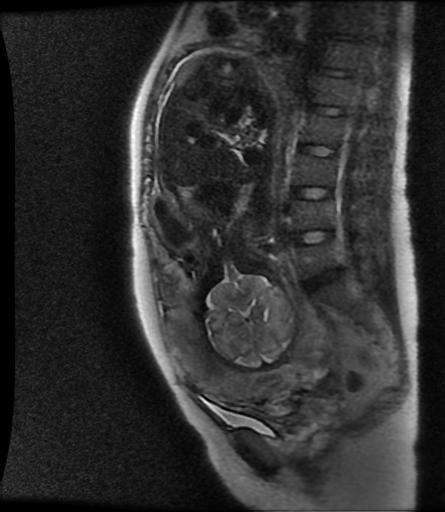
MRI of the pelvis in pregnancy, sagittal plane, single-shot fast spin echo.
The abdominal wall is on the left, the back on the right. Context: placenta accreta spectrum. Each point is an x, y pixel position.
Fetal trunk: (228, 102).
Maternal vertebral body: (323, 128) and (314, 213).
Fetal brain: (250, 331).
Placenta: (227, 385).
Cervix: (300, 397).